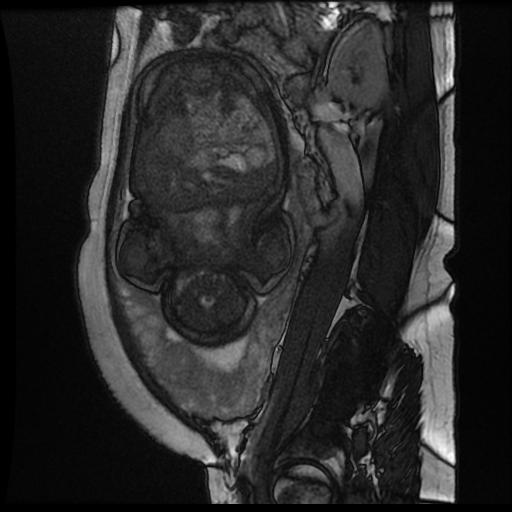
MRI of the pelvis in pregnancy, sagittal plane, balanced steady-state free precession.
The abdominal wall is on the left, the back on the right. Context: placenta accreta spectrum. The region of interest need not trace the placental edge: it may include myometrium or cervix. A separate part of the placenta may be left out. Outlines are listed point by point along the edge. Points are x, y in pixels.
Position of the region of interest for placenta accreta: outline 298,269 288,321 274,348 266,397 246,417 216,419 179,405 162,387 129,328 114,277 143,290 158,303 164,312 165,337 187,345 209,367 232,378 246,357 262,308.
- The region spans about 30% of the picture's height.
- It fills about 4% of the picture.